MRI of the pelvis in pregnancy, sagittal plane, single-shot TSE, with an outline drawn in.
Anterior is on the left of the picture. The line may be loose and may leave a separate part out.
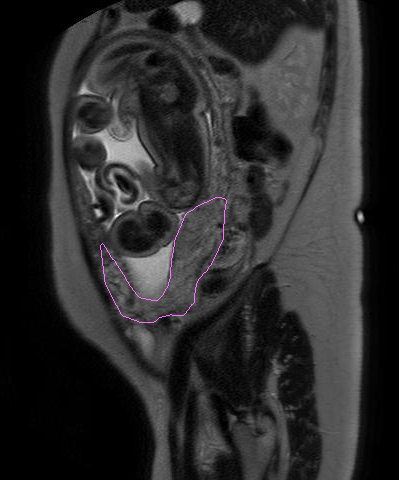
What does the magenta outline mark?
The region of interest for placenta accreta. From top to bottom the region covers roughly 25% of the picture.